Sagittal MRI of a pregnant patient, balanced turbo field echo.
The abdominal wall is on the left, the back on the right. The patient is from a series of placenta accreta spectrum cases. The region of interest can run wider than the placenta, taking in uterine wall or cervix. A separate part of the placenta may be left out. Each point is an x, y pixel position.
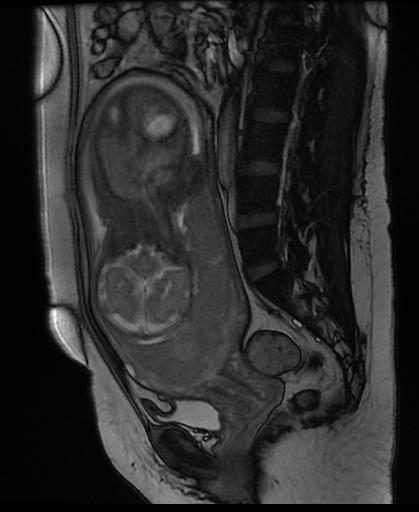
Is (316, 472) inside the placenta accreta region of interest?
No, it lies outside the region.
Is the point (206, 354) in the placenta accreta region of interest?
Yes, it lies within the region.
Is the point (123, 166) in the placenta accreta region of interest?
No, it lies outside the region.